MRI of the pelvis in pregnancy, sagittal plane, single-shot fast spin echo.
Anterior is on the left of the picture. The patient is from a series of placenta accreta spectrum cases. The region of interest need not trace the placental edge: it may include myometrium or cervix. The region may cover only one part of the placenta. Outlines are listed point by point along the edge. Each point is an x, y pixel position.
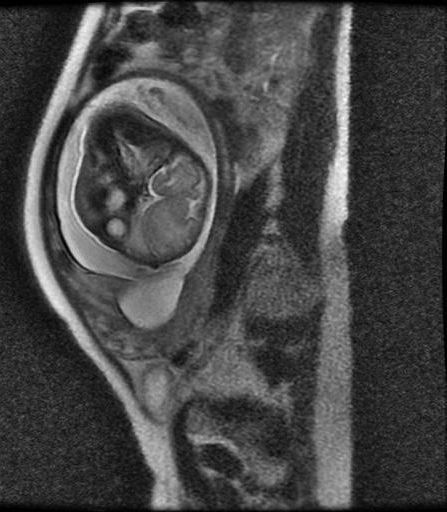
Position of the region of interest for placenta accreta: outline (214, 230) (225, 231) (213, 292) (198, 334) (165, 355) (144, 358) (114, 356) (93, 331) (67, 285) (85, 274) (126, 279) (130, 282) (114, 294) (119, 311) (129, 325) (146, 332) (163, 328) (177, 313) (186, 278).
Measurements: The region takes up about 3% of the picture's area. It spans about 25% of the picture's height.